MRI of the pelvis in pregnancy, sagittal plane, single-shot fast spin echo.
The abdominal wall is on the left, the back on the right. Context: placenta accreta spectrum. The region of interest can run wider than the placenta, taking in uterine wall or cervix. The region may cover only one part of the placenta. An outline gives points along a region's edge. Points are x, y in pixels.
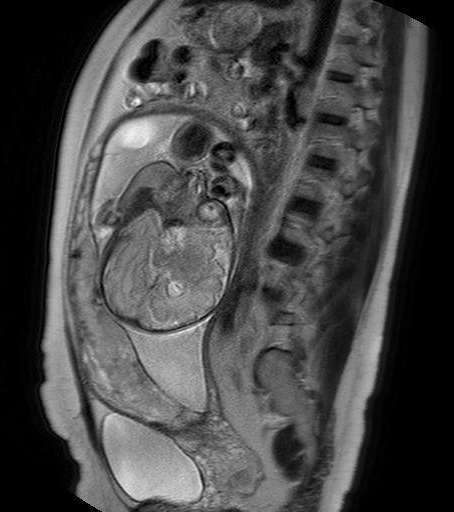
- The region of interest for placenta accreta spans about 45% of the picture's height.
Position of the region of interest for placenta accreta: outline 86,209 93,233 96,288 105,309 127,334 141,368 160,392 203,414 205,418 191,431 169,434 120,414 95,394 85,378 69,290 69,257.